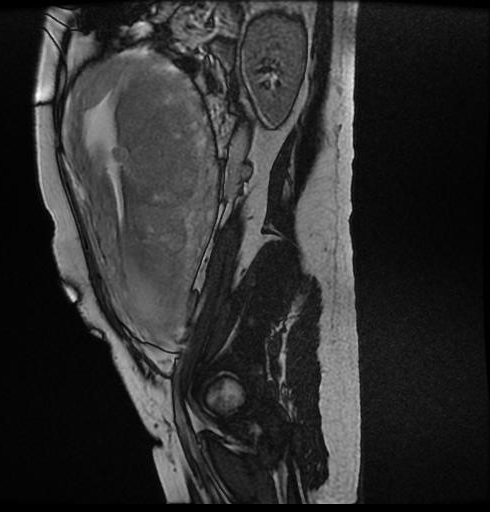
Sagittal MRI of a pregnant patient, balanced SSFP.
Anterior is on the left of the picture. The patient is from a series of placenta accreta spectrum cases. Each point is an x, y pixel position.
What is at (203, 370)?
Iliopsoas muscle.
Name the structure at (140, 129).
Placenta.
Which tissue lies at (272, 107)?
Maternal kidney.
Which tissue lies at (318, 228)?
Subcutaneous fat.